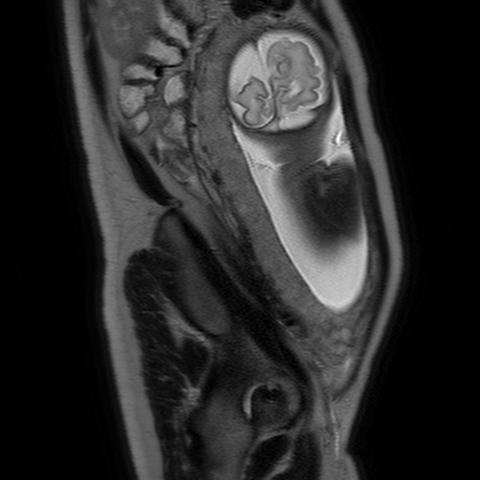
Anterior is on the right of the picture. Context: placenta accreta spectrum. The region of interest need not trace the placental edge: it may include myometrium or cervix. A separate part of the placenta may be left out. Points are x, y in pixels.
Sagittal MRI of a pregnant patient.
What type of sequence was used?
Single-shot turbo spin echo.
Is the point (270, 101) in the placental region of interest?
No, it lies outside the region.
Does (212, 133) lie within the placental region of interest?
Yes.